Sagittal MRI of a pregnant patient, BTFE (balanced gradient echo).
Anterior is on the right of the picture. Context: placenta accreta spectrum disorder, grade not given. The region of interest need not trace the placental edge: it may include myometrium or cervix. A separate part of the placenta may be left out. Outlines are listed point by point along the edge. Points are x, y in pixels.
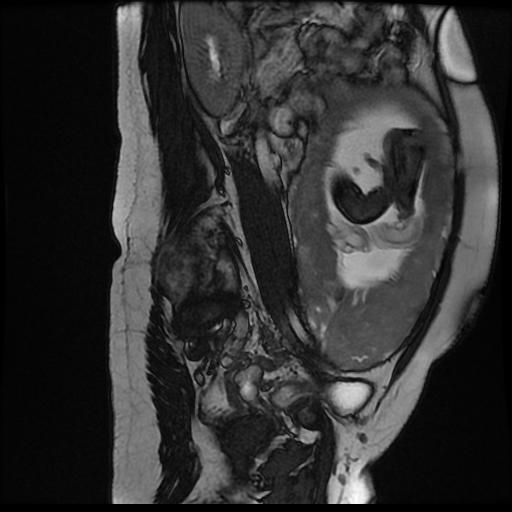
Measurements: The region of interest for placenta accreta takes up about 7% of the picture's area. It spans about 50% of the picture's height.
Position of the region of interest for placenta accreta: outline 429,106 424,231 411,258 376,287 352,291 342,281 327,236 325,174 337,124 328,116 290,187 295,264 311,331 344,372 371,369 399,348 421,315 440,263 452,216 453,159 449,134.